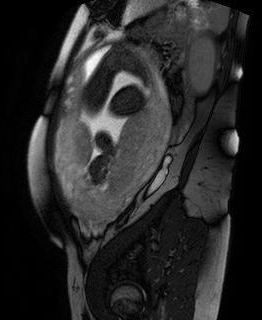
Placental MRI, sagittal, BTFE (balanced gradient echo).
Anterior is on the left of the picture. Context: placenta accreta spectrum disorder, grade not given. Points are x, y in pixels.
Position of the maternal bowel: (163, 28) and (174, 82).
Position of the placenta: (159, 111) and (133, 135).
Position of the subcutaneous fat: (209, 186).
Position of the iliopsoas muscle: (141, 235) and (112, 266).
Position of the gluteal muscle: (185, 274).